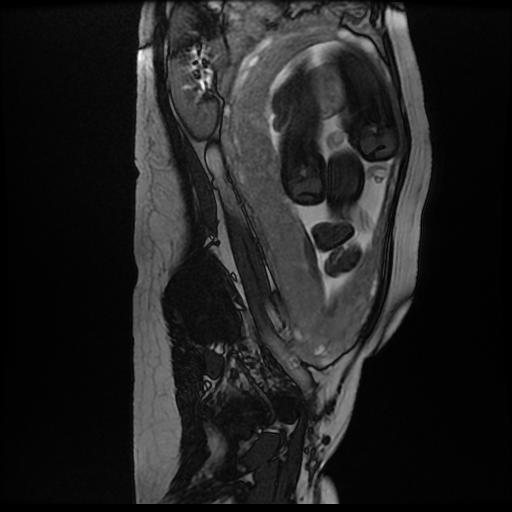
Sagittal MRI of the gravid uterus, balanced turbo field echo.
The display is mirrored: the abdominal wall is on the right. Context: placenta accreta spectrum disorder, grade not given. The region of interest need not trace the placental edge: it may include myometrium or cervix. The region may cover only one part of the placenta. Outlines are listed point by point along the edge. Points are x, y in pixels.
The placenta accreta region of interest fills about 7% of the picture. It spans about 65% of the picture's height.
Placenta accreta region of interest: outline 316,23 266,33 247,54 223,110 221,147 265,251 296,351 319,368 350,350 364,330 378,289 380,244 377,233 357,278 325,308 306,231 279,190 266,116 272,77 301,49 342,37 333,25.